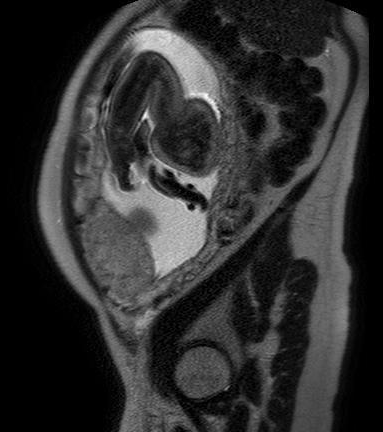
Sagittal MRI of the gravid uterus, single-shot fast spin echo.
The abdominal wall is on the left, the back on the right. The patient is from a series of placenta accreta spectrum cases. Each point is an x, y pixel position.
Position of the fetal trunk: (166, 114).
Position of the fetal limb: (118, 136).
Position of the maternal bowel: (280, 161).
Position of the placenta: (88, 251) and (133, 251).
Position of the iliopsoas muscle: (172, 324).
Position of the gluteal muscle: (292, 329).
Position of the femoral head: (203, 371).